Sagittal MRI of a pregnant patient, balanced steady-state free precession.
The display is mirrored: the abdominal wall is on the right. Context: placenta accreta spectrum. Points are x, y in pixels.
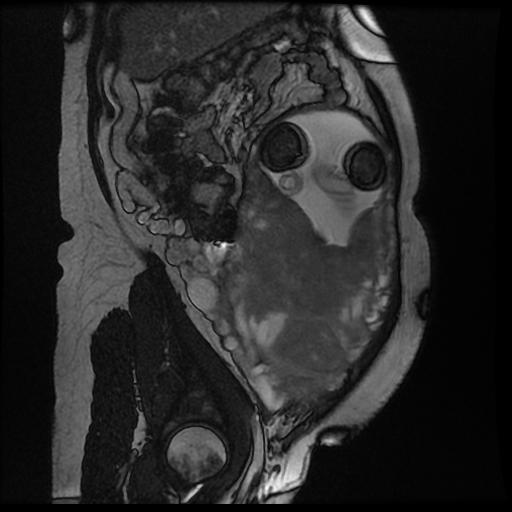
Position of the maternal liver: (137, 34).
Position of the maternal bowel: (125, 176).
Position of the amniotic fluid: (318, 207).
Position of the placenta: (267, 245).
Position of the subcutaneous fat: (91, 250).
Position of the gluteal muscle: (113, 419) and (142, 476).